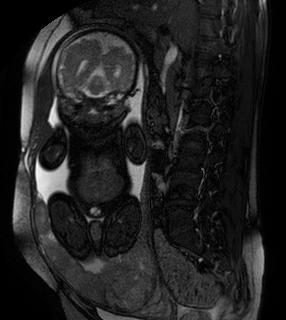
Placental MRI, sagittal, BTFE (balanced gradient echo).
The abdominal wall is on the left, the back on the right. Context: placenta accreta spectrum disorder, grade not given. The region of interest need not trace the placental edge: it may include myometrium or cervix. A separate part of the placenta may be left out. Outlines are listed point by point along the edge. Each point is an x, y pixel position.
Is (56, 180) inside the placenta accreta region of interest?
No, it lies outside the region.
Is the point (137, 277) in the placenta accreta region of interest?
Yes.
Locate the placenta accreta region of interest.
Placenta accreta region of interest: outline 146,187 155,258 173,304 156,312 121,315 84,301 46,264 34,237 31,203 40,199 53,239 82,269 98,275 104,265 126,258 137,246.